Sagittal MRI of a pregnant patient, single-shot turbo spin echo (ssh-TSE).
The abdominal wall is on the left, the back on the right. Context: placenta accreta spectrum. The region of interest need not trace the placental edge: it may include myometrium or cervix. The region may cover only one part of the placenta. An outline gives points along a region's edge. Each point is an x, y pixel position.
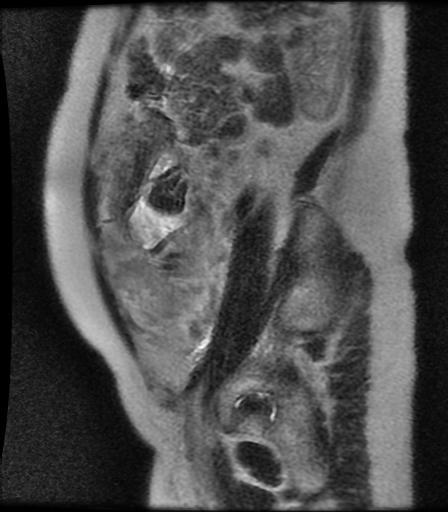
The region of interest for placenta accreta fills about 9% of the picture.
Region of interest for placenta accreta: outline 133,113 164,118 171,131 125,223 144,249 170,248 191,207 187,143 218,147 232,160 230,241 218,302 202,331 178,342 144,339 101,260 96,201 104,147 107,134.